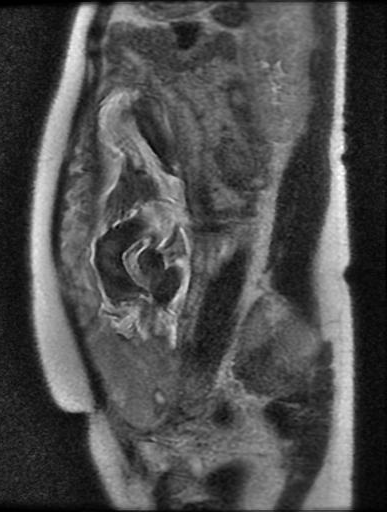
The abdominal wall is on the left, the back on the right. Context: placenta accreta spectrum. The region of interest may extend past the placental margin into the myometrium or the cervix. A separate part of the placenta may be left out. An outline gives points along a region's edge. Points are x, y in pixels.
Sagittal MRI of a pregnant patient, single-shot turbo spin echo (ssh-TSE).
Measurements: At its thickest the placental region of interest measures about 40% of its long extent.
Placental region of interest: outline 76,244 89,247 106,327 123,339 156,338 180,347 184,380 174,414 152,434 130,429 105,400 85,351 62,269 68,245.